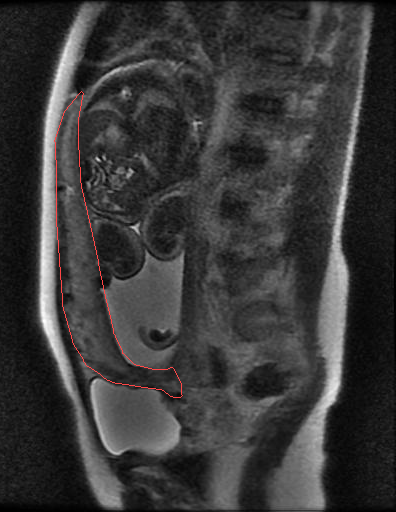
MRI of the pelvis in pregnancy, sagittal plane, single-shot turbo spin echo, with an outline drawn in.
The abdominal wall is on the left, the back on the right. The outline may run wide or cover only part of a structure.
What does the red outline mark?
The placental region of interest. At its thickest the region measures about 15% of its long extent. It fills about 5% of the picture.